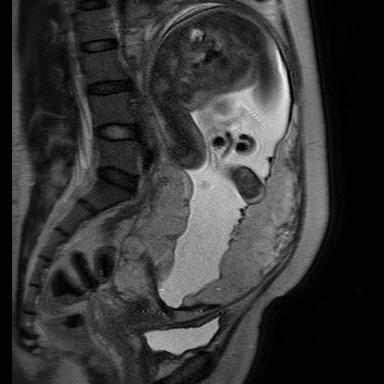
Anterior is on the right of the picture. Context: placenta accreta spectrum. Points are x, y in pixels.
MRI of the pelvis in pregnancy, sagittal plane, single-shot TSE.
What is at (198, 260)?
Amniotic fluid.
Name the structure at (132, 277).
Cervix.
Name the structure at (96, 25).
Maternal vertebral body.
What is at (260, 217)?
Placenta.